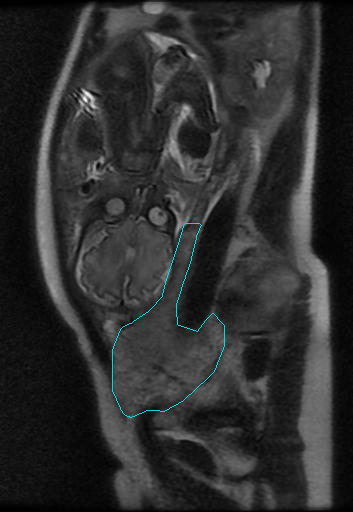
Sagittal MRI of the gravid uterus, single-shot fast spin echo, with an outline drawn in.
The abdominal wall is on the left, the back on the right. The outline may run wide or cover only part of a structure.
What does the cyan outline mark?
The placental region of interest. It takes up about 5% of the picture's area.